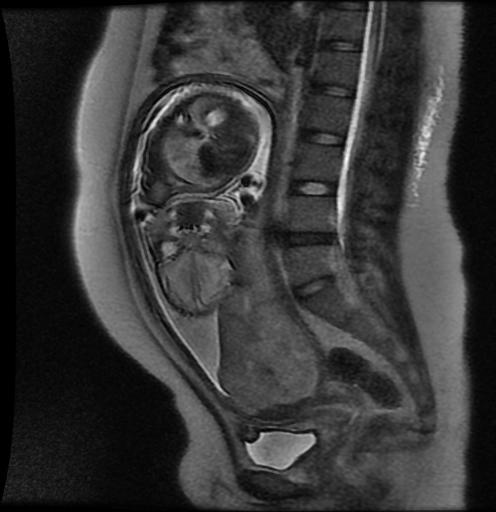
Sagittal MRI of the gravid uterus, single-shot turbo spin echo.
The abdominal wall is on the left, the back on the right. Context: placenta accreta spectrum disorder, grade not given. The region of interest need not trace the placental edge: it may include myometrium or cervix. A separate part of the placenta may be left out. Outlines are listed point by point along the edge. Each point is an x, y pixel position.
Position of the placenta accreta region of interest: outline 269,198 266,225 275,265 323,353 323,380 348,383 362,397 346,425 261,424 240,414 220,385 218,311 239,292 246,223.
From top to bottom the region covers roughly 45% of the picture.